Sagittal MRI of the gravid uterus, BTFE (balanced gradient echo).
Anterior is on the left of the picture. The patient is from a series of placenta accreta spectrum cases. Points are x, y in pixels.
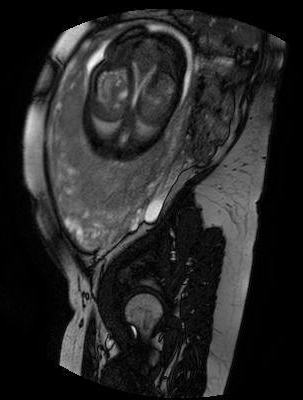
Position of the maternal bowel: (209, 68).
Position of the placenta: (70, 126).
Position of the subcutaneous fat: (236, 173) and (216, 213).
Position of the gluteal muscle: (200, 299).
Position of the hip or thigh muscle: (135, 352).